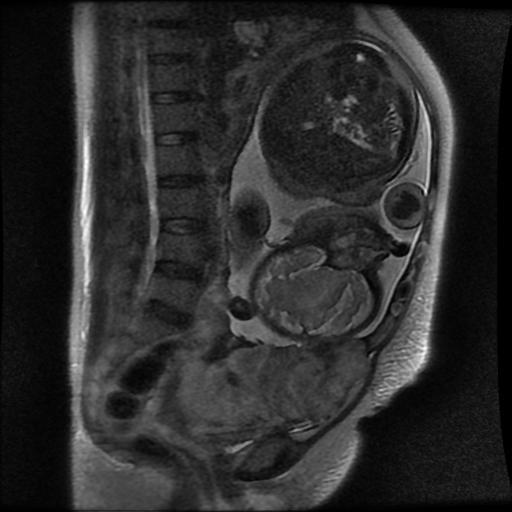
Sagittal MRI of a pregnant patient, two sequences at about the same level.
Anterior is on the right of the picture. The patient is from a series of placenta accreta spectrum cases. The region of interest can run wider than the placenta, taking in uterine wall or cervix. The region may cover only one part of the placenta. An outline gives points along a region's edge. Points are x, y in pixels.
Image 1, single-shot TSE: placenta accreta region of interest, outline 224,261 209,272 191,305 190,325 153,386 151,428 221,445 275,428 295,433 328,420 366,371 367,336 292,345 233,334.
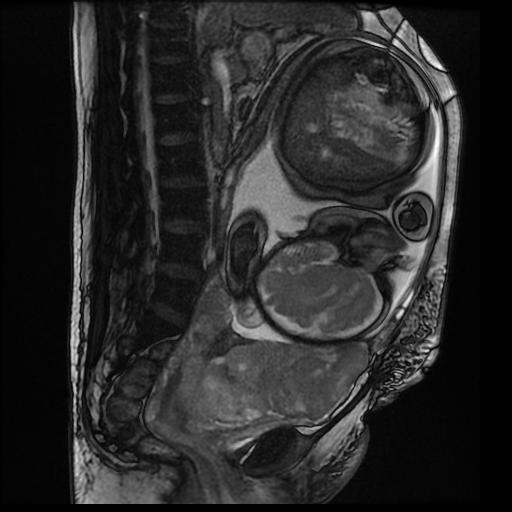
Image 2, balanced turbo field echo: region of interest, outline 214,263 186,336 149,395 147,427 183,451 202,454 279,427 324,421 352,391 371,352 367,342 313,346 236,334.